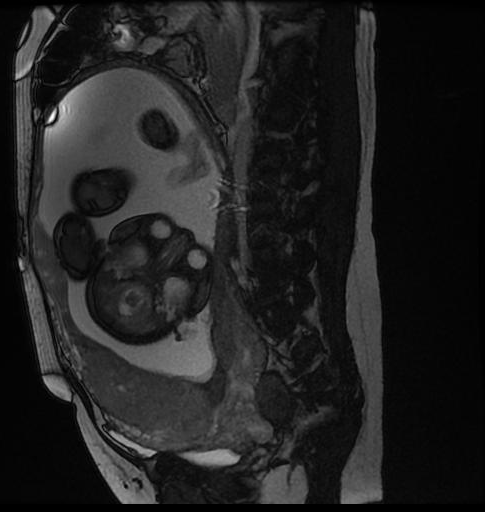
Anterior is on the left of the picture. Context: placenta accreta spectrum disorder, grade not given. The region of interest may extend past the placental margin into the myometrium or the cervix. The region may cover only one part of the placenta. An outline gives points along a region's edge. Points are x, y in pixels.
Sagittal MRI of the gravid uterus, BTFE (balanced gradient echo).
The placental region of interest fills about 8% of the picture.
Position of the placental region of interest: outline (226, 211) (233, 245) (228, 264) (267, 347) (253, 393) (269, 433) (263, 443) (239, 454) (228, 448) (166, 452) (148, 447) (117, 430) (102, 415) (68, 364) (36, 269) (37, 231) (39, 226) (57, 257) (68, 307) (84, 338) (140, 373) (201, 386) (211, 381) (218, 361) (212, 335) (212, 294) (217, 234).